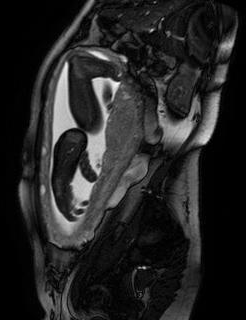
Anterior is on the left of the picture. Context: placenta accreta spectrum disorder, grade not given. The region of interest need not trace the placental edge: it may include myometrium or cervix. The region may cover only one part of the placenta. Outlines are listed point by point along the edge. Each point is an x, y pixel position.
MRI of the pelvis in pregnancy, sagittal plane, balanced steady-state free precession.
The region of interest for placenta accreta is at most about 25% as thick as it is long.
Position of the region of interest for placenta accreta: outline 124,83 135,87 143,108 142,141 99,224 90,231 85,224 89,200 93,185 103,170 107,149 107,124 112,104 119,87.